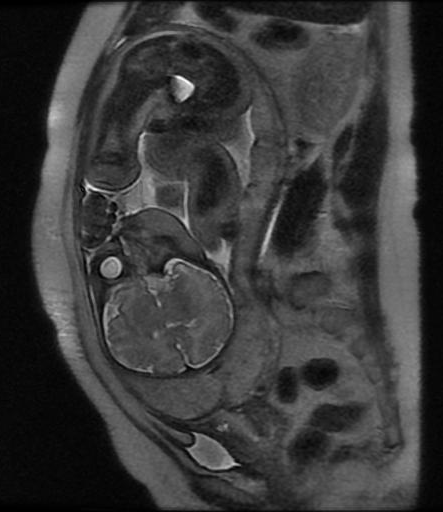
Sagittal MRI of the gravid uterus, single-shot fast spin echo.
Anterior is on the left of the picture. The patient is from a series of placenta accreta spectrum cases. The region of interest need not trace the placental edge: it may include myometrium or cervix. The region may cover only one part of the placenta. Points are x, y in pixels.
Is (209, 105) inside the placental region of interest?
No, it lies outside the region.
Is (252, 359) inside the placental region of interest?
Yes, it lies within the region.
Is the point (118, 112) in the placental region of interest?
No, it is outside.